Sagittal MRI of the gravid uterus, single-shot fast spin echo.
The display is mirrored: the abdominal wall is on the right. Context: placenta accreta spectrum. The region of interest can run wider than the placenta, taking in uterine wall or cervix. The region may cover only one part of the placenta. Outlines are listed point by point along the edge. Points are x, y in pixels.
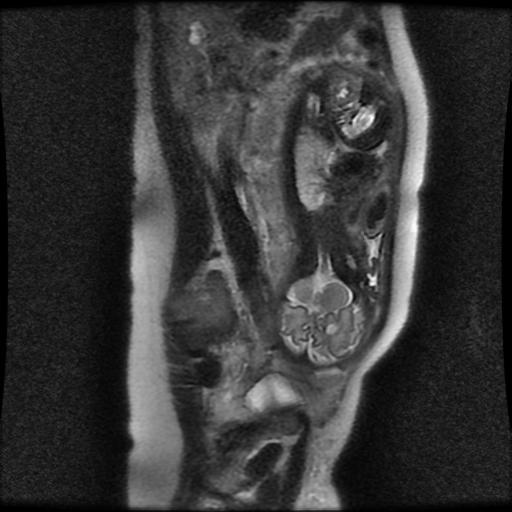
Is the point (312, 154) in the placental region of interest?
No.
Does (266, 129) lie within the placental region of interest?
Yes, it lies within the region.
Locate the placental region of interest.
Placental region of interest: outline (302, 67) (268, 77) (248, 97) (242, 139) (259, 251) (275, 299) (293, 252) (283, 212) (281, 152).